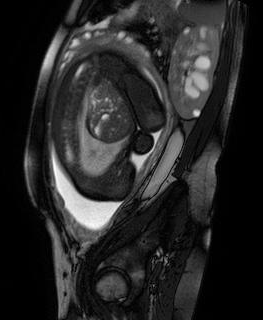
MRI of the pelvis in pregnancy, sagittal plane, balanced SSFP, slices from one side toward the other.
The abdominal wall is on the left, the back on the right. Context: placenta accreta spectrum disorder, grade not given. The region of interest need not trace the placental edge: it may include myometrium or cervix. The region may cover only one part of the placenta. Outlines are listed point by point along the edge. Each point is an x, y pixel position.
Image 1: region of interest for placenta accreta, outline 50,163 50,167 53,173 54,187 60,195 63,205 77,225 87,230 99,231 110,222 105,231 98,235 94,241 89,243 79,240 64,222 53,198 50,176.
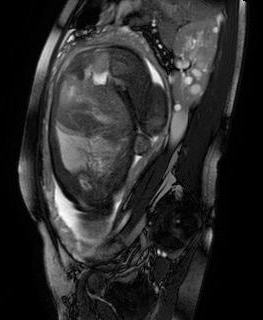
Image 2: region of interest, outline 44,128 49,161 49,174 53,186 54,211 67,231 75,239 83,243 95,244 93,251 79,259 74,258 63,246 52,221 43,182 41,139.
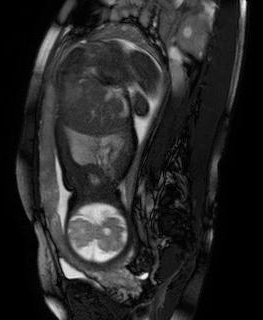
Image 3: region of interest, outline 49,80 53,84 54,91 51,140 54,176 57,183 55,208 58,215 64,246 77,261 94,269 104,269 119,265 123,266 136,281 133,287 114,288 104,286 94,277 88,276 83,271 73,266 64,259 63,254 59,250 47,227 39,195 38,136 43,95.
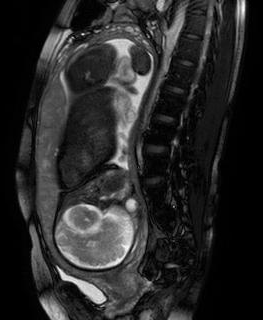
Image 4: region of interest, outline 54,76 59,78 64,111 53,157 56,195 52,217 51,242 58,256 73,269 99,274 110,270 131,268 137,280 137,291 133,298 120,298 111,294 92,279 67,274 56,262 42,233 35,197 37,182 36,136 41,96 46,85.
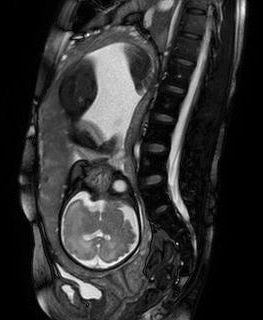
Image 5: region of interest, outline 59,74 57,95 66,114 69,142 69,166 55,217 59,243 71,262 92,272 120,269 141,249 143,264 140,272 143,284 132,296 121,299 110,291 92,282 84,282 65,271 47,237 39,205 38,112.
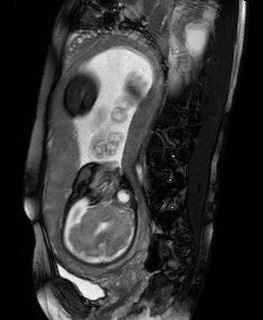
Image 6: region of interest, outline 71,64 76,64 64,84 61,106 77,136 78,160 63,204 59,239 74,261 93,268 110,267 124,260 135,244 138,203 132,180 122,165 123,155 127,133 141,102 152,87 161,86 159,107 133,161 149,219 149,237 141,276 126,292 107,290 65,269 57,261 44,226 42,192 52,98.
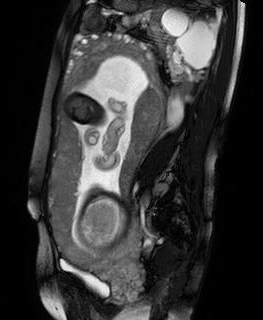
Image 7: region of interest, outline 84,51 98,59 96,71 70,87 61,104 76,129 80,143 69,237 97,260 114,255 119,250 132,223 133,206 123,191 121,178 132,143 133,105 148,85 154,86 164,96 167,105 164,125 143,152 130,181 131,198 138,217 141,260 139,276 130,286 111,284 67,262 51,230 48,183 56,135 57,103 68,58.
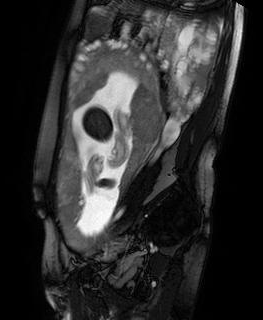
Image 8: region of interest, outline 140,84 148,85 160,95 162,99 159,100 167,112 167,121 161,130 157,147 120,194 121,180 133,149 130,100.
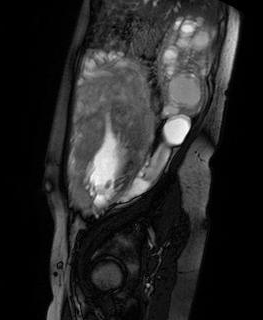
Image 9: region of interest, outline 119,101 150,107 152,116 151,142 119,196 105,208 94,213 84,214 82,209 75,204 68,170 74,119 86,109 97,110 102,116 101,139 82,173 83,183 90,192 92,204 99,208 109,202 120,190 134,167 132,157 125,143 114,131 114,105.
The region is largest on image 7.